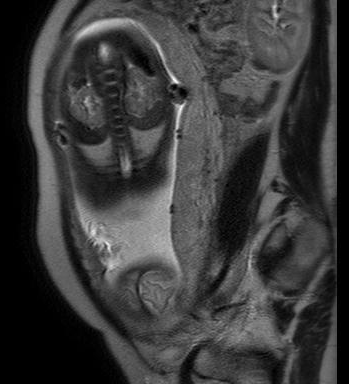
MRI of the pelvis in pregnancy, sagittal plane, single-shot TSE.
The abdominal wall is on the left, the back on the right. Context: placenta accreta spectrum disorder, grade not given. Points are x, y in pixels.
{"paraspinal muscle": "(312, 76) and (300, 161)", "fetal trunk": "(117, 120)", "placenta": "(206, 171) and (182, 197)", "iliopsoas muscle": "(236, 216)", "umbilical cord": "(108, 234)", "amniotic fluid": "(146, 236)"}